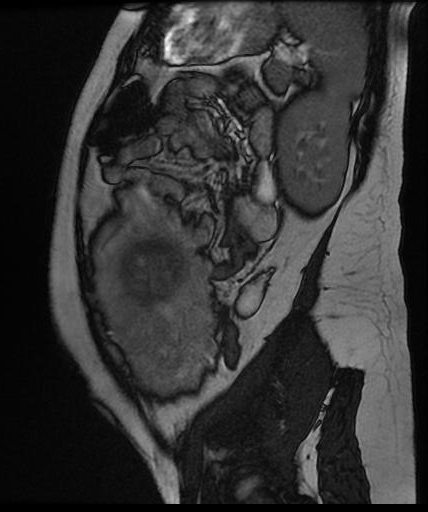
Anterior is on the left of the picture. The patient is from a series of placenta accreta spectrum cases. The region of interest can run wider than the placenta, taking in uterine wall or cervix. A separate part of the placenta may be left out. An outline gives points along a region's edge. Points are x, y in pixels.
Sagittal MRI of the gravid uterus, balanced turbo field echo, slices from one side toward the other.
Image 1: placental region of interest, outline 203,258 211,267 203,280 211,285 211,302 219,313 212,330 213,363 198,371 195,389 186,394 177,391 171,400 156,398 138,381 111,336 101,300 113,285 166,322 191,270.
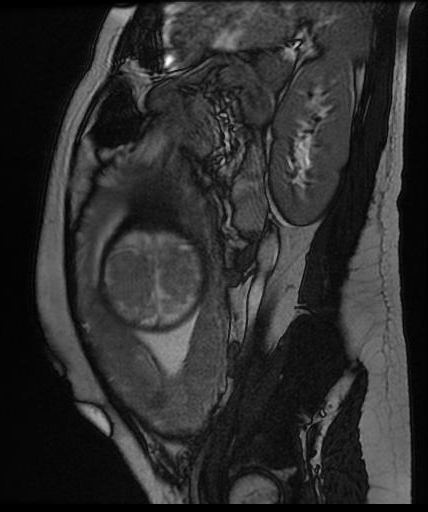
Image 2: region of interest, outline 90,284 167,380 182,370 212,292 225,317 223,372 220,396 200,431 188,438 159,432 128,408 81,325 83,287.
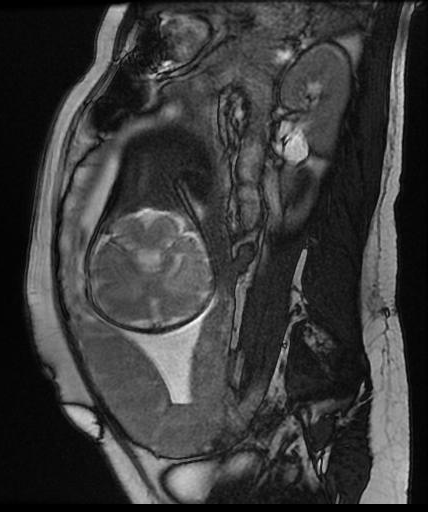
Image 3: region of interest, outline 73,297 84,310 138,348 177,407 193,403 196,339 209,311 228,303 232,319 226,388 237,407 242,436 227,447 187,457 163,457 122,436 75,352 67,324 67,305.
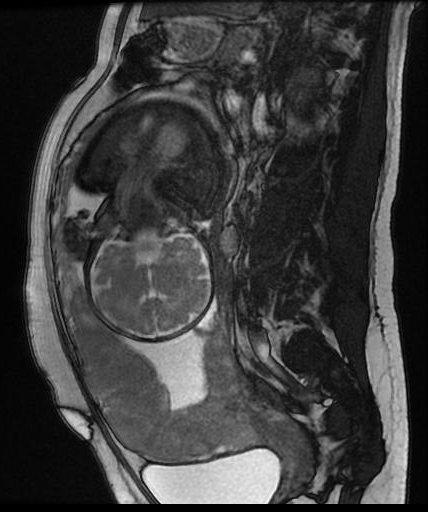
Image 4: region of interest, outline 77,284 101,327 156,370 152,378 165,388 169,410 206,401 204,345 216,321 223,323 249,390 300,424 296,449 282,458 249,447 202,463 165,465 125,448 102,417 70,337 67,317.
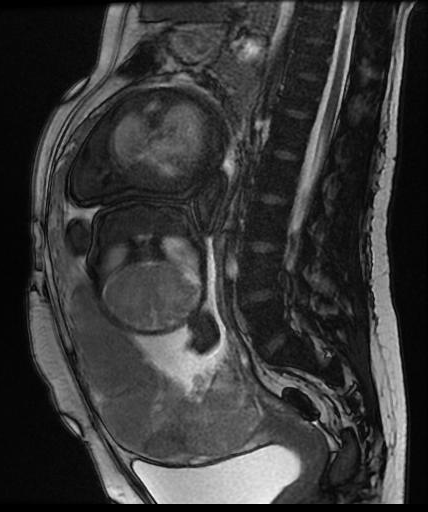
Image 5: region of interest, outline 81,284 92,307 163,376 177,402 203,402 218,343 238,331 254,373 319,433 318,450 302,458 274,441 190,465 126,449 97,410 78,367 67,316 70,296.
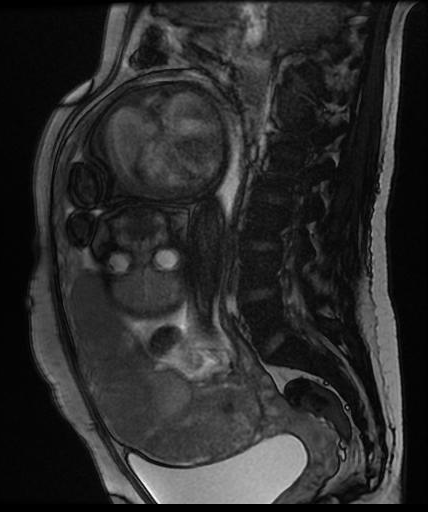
Image 6: region of interest, outline 82,270 96,271 120,328 146,359 159,371 175,367 199,390 238,374 238,331 292,410 329,428 318,450 307,458 305,442 281,431 199,465 126,449 84,385 67,326.
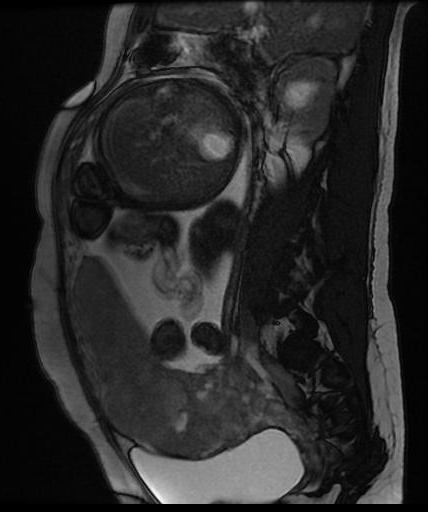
Image 7: region of interest, outline 82,254 117,283 159,359 195,376 239,357 282,401 291,418 287,433 268,426 200,458 162,454 123,436 92,389 72,326 68,287.
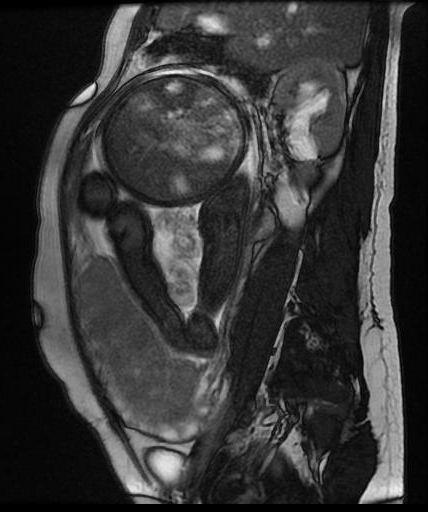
Image 8: region of interest, outline 93,257 109,258 133,305 168,345 169,358 220,362 222,380 198,437 168,441 128,427 101,388 70,287 76,268.
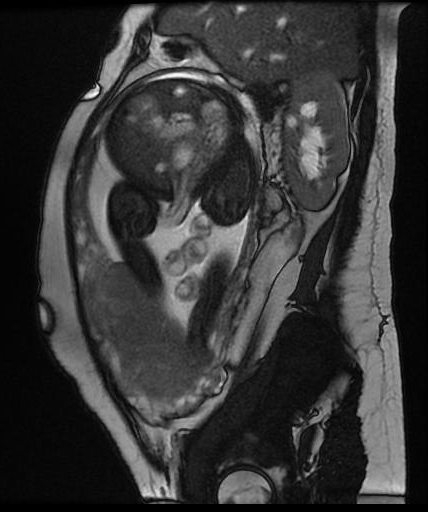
Image 9: region of interest, outline 101,263 129,271 180,332 188,362 207,359 222,366 218,391 204,396 191,415 168,415 168,423 156,426 119,393 83,303 85,274.
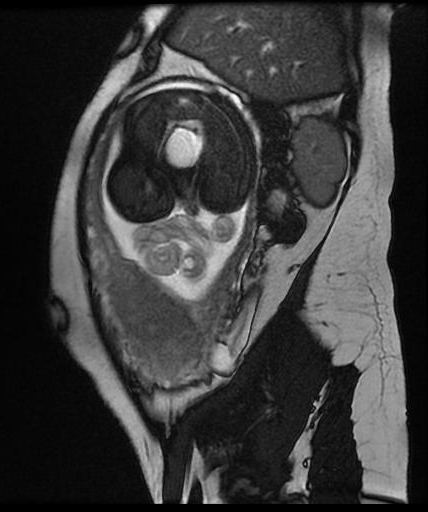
Image 10: region of interest, outline 117,260 131,261 194,311 211,349 204,383 153,384 147,392 140,383 103,314 97,288 106,266.